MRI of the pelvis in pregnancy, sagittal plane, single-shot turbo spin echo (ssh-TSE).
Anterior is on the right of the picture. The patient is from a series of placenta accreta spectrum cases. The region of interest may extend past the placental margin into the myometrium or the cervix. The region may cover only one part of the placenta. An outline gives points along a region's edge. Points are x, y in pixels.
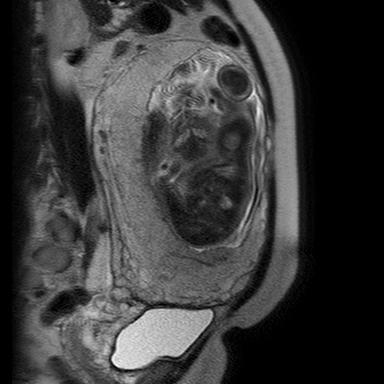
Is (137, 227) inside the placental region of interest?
Yes, it is inside.
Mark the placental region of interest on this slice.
Placental region of interest: outline 179,38 149,42 109,76 99,92 93,126 96,161 107,199 114,283 136,301 210,307 231,300 256,271 266,235 267,201 265,189 254,222 236,246 195,253 165,230 145,188 140,127 162,75 204,41.